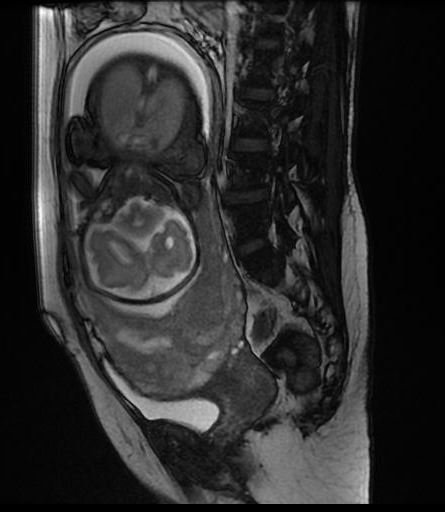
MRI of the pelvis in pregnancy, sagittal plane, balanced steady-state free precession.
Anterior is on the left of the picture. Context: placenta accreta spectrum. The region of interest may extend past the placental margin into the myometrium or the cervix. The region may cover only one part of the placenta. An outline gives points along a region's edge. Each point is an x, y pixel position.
Placenta accreta region of interest: outline 212,189 245,292 247,344 275,376 273,395 258,413 237,415 211,399 159,401 135,392 114,369 75,296 80,273 110,308 154,319 171,315 201,277 197,217.
- The region takes up about 8% of the picture's area.